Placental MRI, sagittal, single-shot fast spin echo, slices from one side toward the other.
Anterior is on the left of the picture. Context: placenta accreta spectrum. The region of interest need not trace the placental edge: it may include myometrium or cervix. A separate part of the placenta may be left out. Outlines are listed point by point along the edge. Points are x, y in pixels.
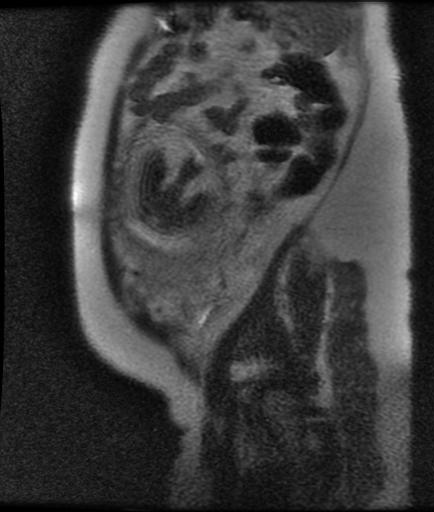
Image 1: placenta accreta region of interest, outline 238,209 234,256 216,304 197,314 161,313 125,268 119,221 141,239 177,252 201,243.
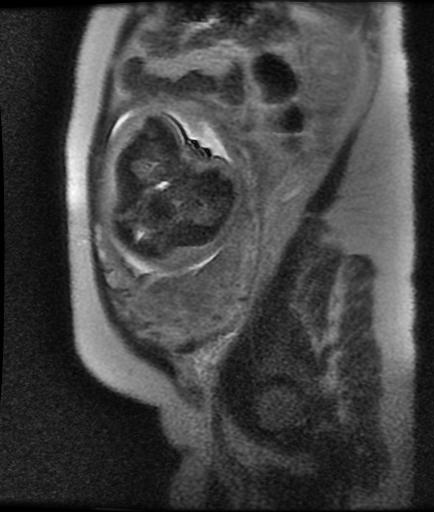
Image 2: region of interest, outline 256,192 262,236 254,276 226,333 188,350 144,342 120,320 104,288 96,212 116,256 134,274 165,279 214,258.
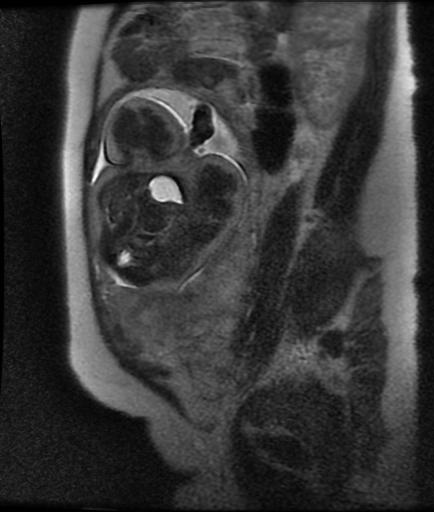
Image 3: region of interest, outline 256,212 255,259 235,340 234,374 218,390 184,391 166,368 138,358 116,338 103,283 180,290.
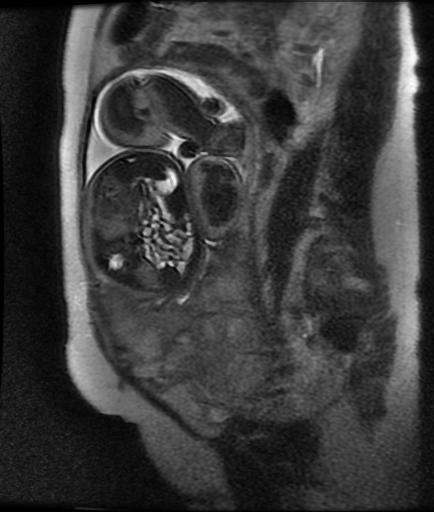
Image 4: region of interest, outline 254,199 254,282 289,356 282,388 262,403 233,409 210,408 188,382 150,388 119,361 103,327 97,283 137,302 184,303.
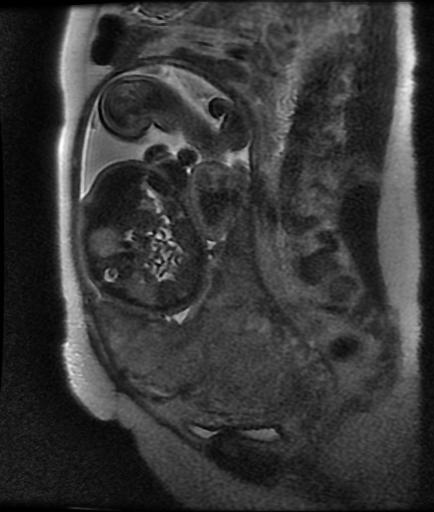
Image 5: region of interest, outline 248,203 265,293 333,371 329,412 298,432 273,423 218,422 178,395 145,394 107,353 95,304 186,322 209,290 226,235.
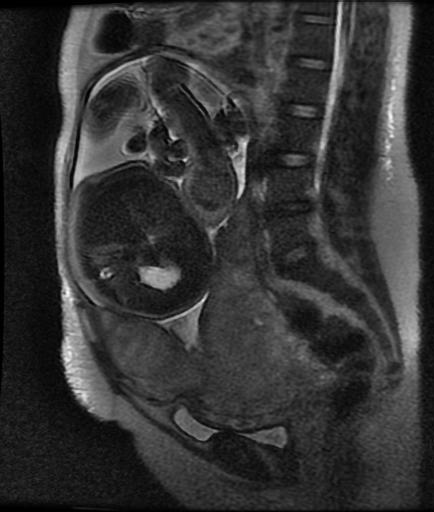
Image 6: region of interest, outline 251,194 263,284 280,320 337,379 330,406 296,419 239,424 192,402 147,399 127,386 111,362 95,308 141,320 195,353 204,351 202,316 215,288 216,239.
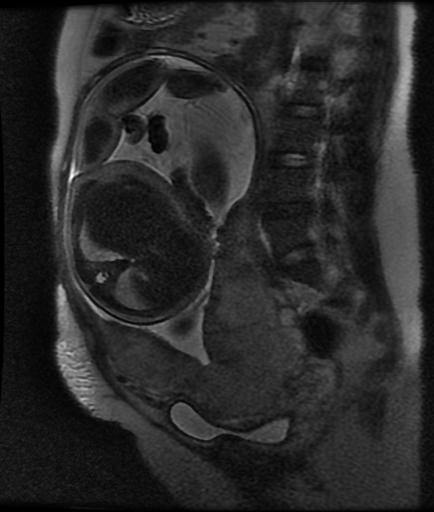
Image 7: region of interest, outline 250,195 264,260 313,364 331,368 334,399 314,416 295,410 259,423 224,423 191,398 158,405 139,399 115,376 93,323 137,330 200,367 211,363 205,320 222,252 220,230 232,206.
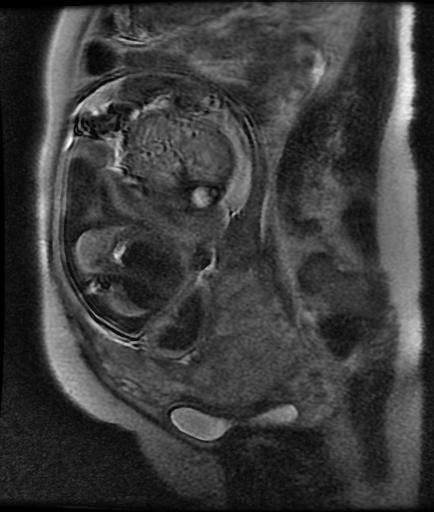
Image 8: region of interest, outline 257,201 263,257 302,361 289,396 267,409 227,410 180,400 151,404 126,392 103,372 81,318 90,332 133,352 181,365 191,360 214,321 220,241.
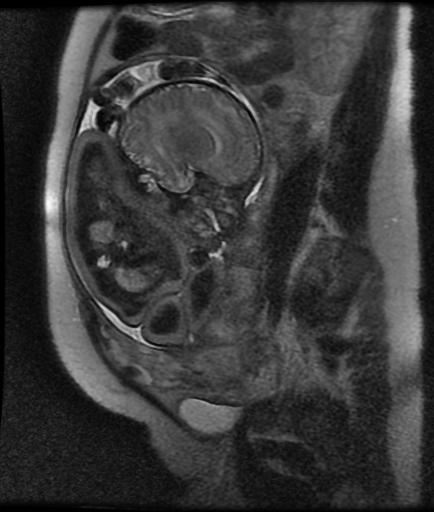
Image 9: region of interest, outline 275,159 257,310 261,334 275,358 270,389 252,401 224,401 143,383 120,363 97,327 93,301 112,327 138,344 159,351 193,346 216,313 226,284 227,252.
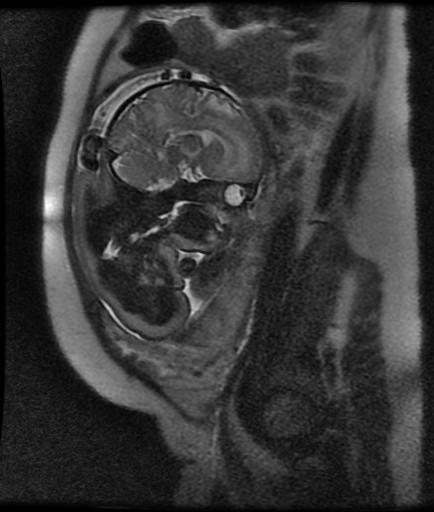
Image 10: region of interest, outline 268,175 274,177 271,224 240,354 217,391 188,395 164,389 133,369 113,342 99,305 110,322 135,342 163,346 182,333 200,306 221,288.
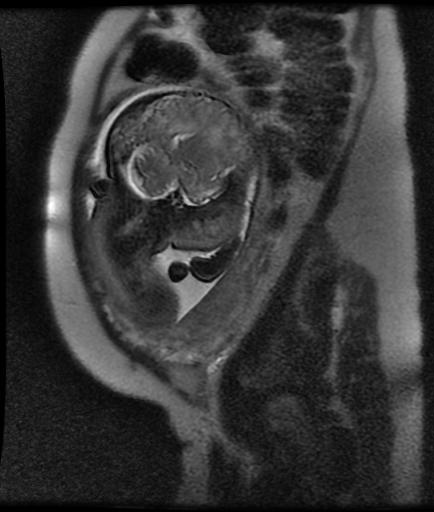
Image 11: region of interest, outline 266,152 268,240 255,286 236,327 217,352 197,366 175,367 131,350 109,320 107,301 142,326 178,324 230,268 247,238.
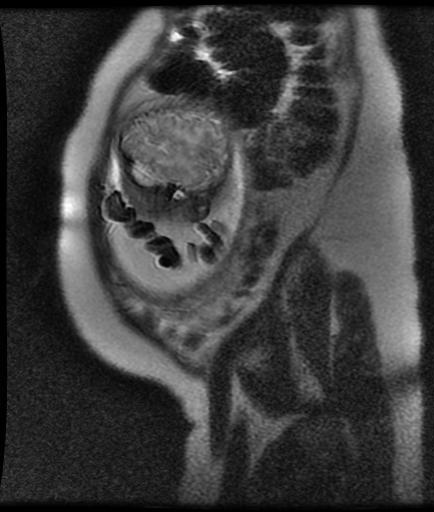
Image 12: region of interest, outline 247,163 249,179 264,199 271,238 249,287 227,317 188,349 153,326 115,288 114,260 130,284 147,291 187,288 232,249 244,214.